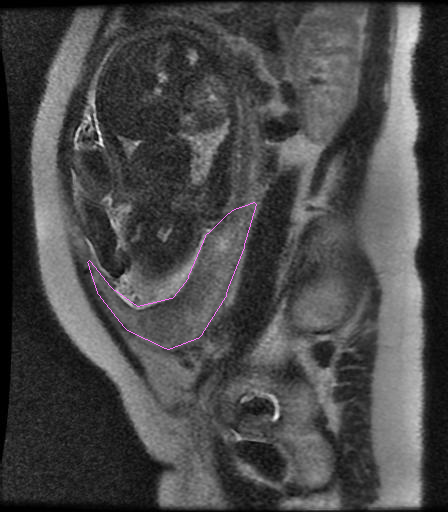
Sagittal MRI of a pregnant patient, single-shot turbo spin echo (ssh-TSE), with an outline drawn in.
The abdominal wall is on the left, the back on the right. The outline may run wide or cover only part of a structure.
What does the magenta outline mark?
The placenta accreta region of interest. It fills about 3% of the picture.